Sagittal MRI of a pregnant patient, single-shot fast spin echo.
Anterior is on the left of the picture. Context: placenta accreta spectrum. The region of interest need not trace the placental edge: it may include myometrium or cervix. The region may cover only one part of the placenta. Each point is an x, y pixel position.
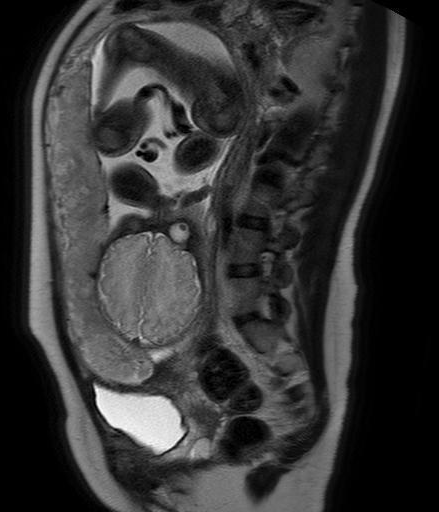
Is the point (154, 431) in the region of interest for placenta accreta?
No, it is outside.
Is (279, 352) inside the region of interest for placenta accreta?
No, it is outside.
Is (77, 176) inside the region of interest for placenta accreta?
Yes, it is inside.